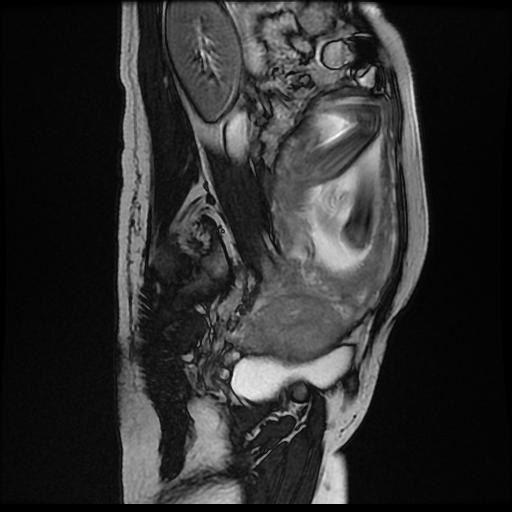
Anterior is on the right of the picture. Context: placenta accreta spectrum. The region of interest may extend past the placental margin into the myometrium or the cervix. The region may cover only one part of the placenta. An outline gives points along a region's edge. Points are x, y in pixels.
MRI of the pelvis in pregnancy, sagittal plane, BTFE (balanced gradient echo).
Placenta accreta region of interest: outline 313,107 302,113 286,135 278,159 274,230 283,247 280,261 256,285 252,306 231,335 246,356 274,356 285,366 312,361 335,349 369,312 391,263 396,238 392,176 382,143 378,229 370,253 340,279 323,275 313,265 312,235 298,176 298,159 314,141.
- The region spans about 50% of the picture's height.